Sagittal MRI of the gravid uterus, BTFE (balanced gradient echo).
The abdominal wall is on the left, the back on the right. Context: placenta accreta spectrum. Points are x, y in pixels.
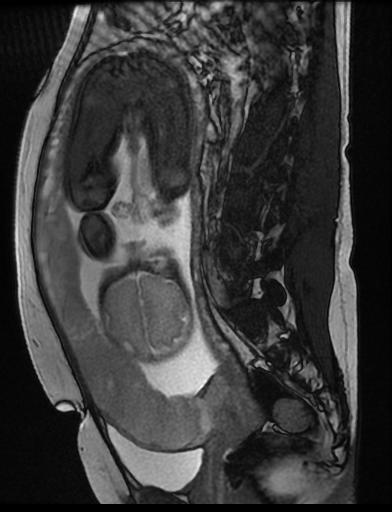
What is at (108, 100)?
Fetal limb.
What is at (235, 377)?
Cervix.
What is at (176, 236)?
Amniotic fluid.
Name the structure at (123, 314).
Fetal brain.